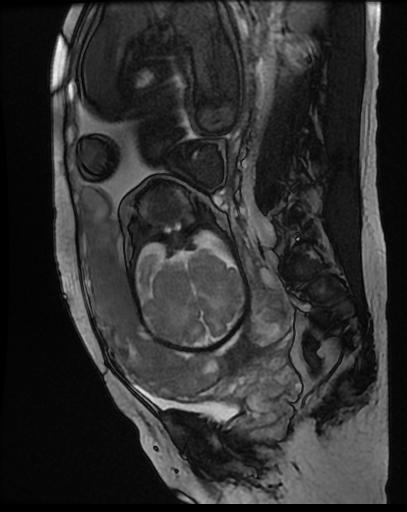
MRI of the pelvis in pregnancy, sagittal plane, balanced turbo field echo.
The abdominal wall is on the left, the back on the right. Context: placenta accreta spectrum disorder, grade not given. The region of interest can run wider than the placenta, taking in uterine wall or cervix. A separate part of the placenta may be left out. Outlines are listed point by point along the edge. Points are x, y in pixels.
The placental region of interest fills about 10% of the picture.
Placental region of interest: outline 243,131 241,204 256,245 279,278 293,311 291,355 300,386 297,396 284,397 279,410 266,414 227,401 164,398 133,383 120,369 99,328 79,249 77,186 92,189 108,203 119,234 130,297 148,337 182,357 224,353 241,336 250,298 248,274 229,210 234,139.